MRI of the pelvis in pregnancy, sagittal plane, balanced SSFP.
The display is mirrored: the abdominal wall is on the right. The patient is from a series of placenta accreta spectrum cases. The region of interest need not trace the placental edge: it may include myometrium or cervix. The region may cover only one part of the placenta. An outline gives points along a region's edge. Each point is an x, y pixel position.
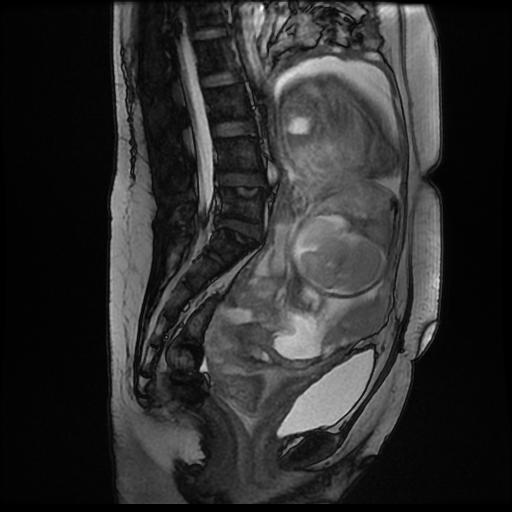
{"placenta accreta region of interest": "outline 285,177 264,245 246,263 215,311 205,341 215,385 231,404 258,414 284,408 330,372 362,338 384,327 393,307 394,252 379,295 343,318 324,339 318,355 291,359 271,347 270,337 287,328 272,305 273,292 284,276 285,234 293,215"}
The region spans about 45% of the picture's height.